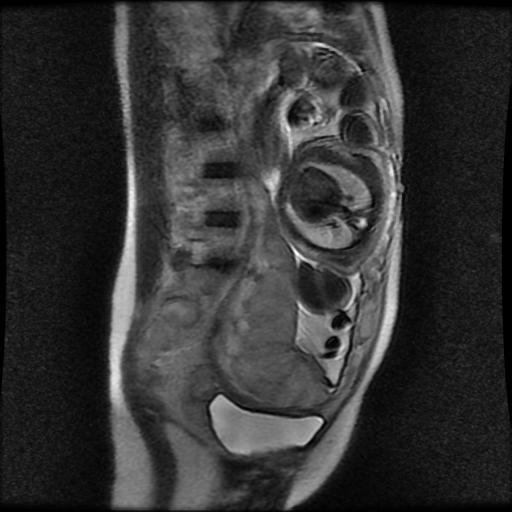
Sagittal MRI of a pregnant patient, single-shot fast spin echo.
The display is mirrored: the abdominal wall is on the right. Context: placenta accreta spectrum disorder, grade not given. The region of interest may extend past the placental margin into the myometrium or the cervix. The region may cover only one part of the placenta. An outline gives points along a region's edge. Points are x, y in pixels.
From top to bottom the placental region of interest covers roughly 40% of the picture. It fills about 5% of the picture.
Placental region of interest: outline 247,193 249,261 223,300 209,351 220,385 241,401 304,410 330,397 313,361 291,347 297,304 291,252 266,199.